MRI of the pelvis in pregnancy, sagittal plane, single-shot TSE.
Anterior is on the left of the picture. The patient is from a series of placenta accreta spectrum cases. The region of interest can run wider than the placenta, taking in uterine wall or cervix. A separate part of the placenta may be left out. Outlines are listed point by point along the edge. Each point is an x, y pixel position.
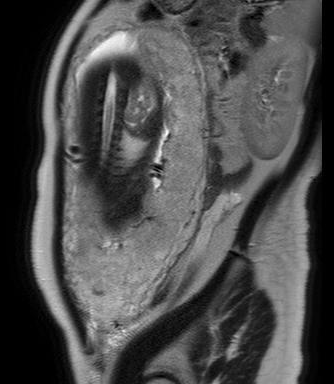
Position of the placenta accreta region of interest: outline 147,25 175,30 196,58 206,101 206,160 198,218 175,264 139,318 115,331 91,321 67,286 61,177 63,162 76,167 93,193 102,232 115,235 137,219 146,197 163,181 167,89 145,61 139,36.
- The region spans about 80% of the picture's height.
- It fills about 16% of the picture.